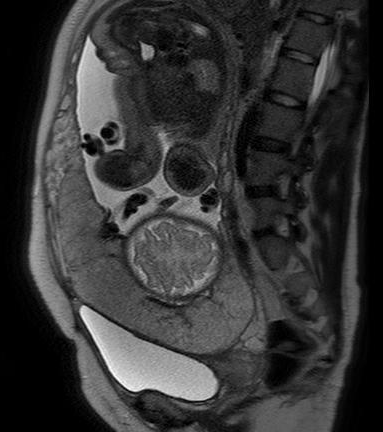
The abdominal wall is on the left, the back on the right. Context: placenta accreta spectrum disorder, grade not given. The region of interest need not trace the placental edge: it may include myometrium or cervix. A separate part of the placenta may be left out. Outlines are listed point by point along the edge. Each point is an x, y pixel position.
Placental MRI, sagittal, single-shot fast spin echo.
Position of the placental region of interest: outline (74, 153) (102, 214) (97, 233) (118, 242) (127, 273) (145, 296) (160, 304) (188, 310) (209, 296) (223, 276) (223, 219) (255, 310) (243, 334) (221, 357) (176, 351) (147, 338) (90, 307) (69, 287) (55, 259) (47, 207) (50, 183).
The region spans about 45% of the picture's height.